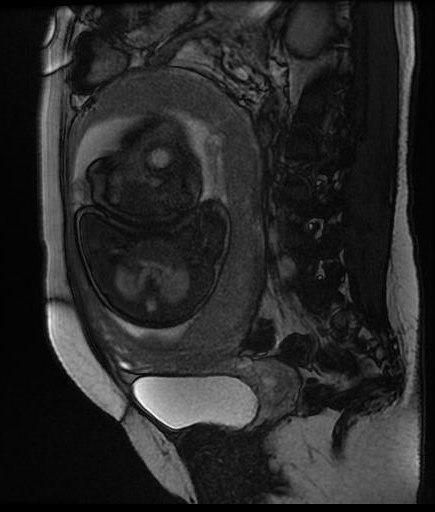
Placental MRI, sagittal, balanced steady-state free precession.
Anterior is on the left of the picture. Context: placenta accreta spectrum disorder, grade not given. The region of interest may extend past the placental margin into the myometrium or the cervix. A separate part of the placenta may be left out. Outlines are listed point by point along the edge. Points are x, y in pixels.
Placental region of interest: outline 157,65 189,67 229,94 250,115 262,151 266,268 249,334 238,356 251,362 278,362 259,387 229,372 167,369 170,358 214,297 230,252 232,223 222,134 191,115 167,110 117,114 88,123 80,135 70,175 66,171 67,135 97,88 128,69.
The region fills about 9% of the picture. It is at most about 15% as thick as it is long.